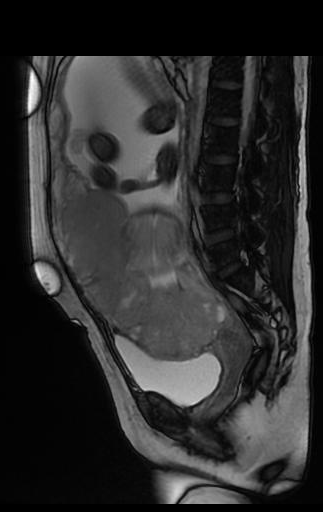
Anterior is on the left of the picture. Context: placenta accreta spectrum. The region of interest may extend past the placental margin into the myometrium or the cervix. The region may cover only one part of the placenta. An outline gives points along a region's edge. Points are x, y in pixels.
Sagittal MRI of a pregnant patient, balanced steady-state free precession.
- The placental region of interest spans about 35% of the picture's height.
Placental region of interest: outline (71, 188) (97, 190) (119, 202) (126, 212) (120, 231) (125, 266) (140, 273) (153, 290) (177, 285) (177, 265) (185, 250) (179, 207) (183, 190) (189, 202) (193, 247) (210, 283) (250, 331) (254, 341) (250, 352) (236, 366) (223, 364) (211, 352) (178, 361) (158, 359) (115, 330) (84, 294) (55, 243) (51, 202) (56, 194).